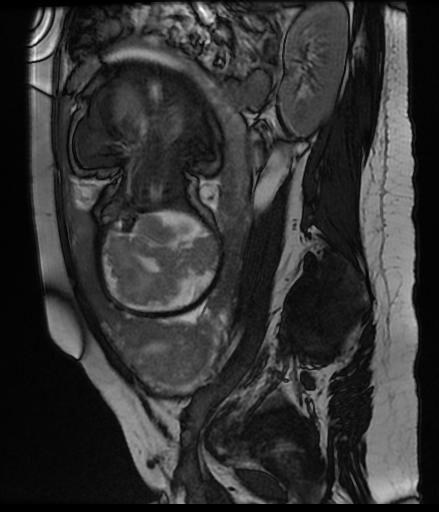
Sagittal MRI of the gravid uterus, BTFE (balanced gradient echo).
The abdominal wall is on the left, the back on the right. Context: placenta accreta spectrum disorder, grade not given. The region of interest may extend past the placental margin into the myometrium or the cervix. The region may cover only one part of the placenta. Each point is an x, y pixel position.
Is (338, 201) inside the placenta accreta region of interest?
No.